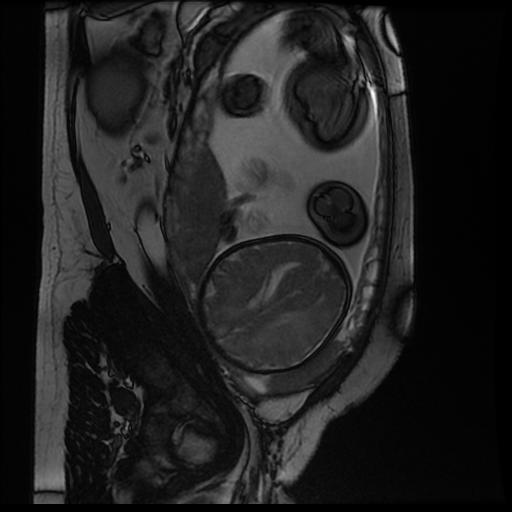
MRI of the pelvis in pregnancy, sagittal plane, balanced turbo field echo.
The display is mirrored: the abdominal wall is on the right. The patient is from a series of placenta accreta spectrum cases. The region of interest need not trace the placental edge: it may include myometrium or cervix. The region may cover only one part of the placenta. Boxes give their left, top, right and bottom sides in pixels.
Region of interest for placenta accreta: box left=165, top=128, right=224, bottom=284.
The region is at most about 40% as thick as it is long.